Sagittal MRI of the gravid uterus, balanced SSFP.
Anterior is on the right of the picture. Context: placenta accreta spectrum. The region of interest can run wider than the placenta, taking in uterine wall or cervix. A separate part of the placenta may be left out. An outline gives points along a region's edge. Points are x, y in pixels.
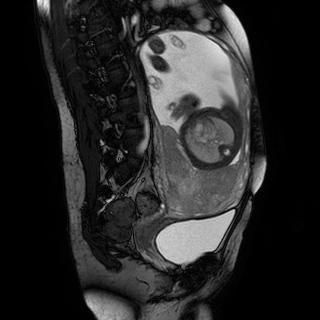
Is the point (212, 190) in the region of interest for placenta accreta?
Yes, it is inside.
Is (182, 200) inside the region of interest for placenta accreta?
Yes, it lies within the region.
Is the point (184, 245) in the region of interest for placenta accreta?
No, it is outside.
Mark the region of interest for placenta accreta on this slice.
Region of interest for placenta accreta: outline (163, 125) (153, 128) (155, 162) (151, 177) (163, 206) (157, 215) (143, 220) (141, 217) (135, 236) (140, 244) (148, 242) (166, 224) (212, 217) (235, 205) (243, 193) (249, 167) (244, 157) (221, 171) (191, 169) (180, 154) (175, 132).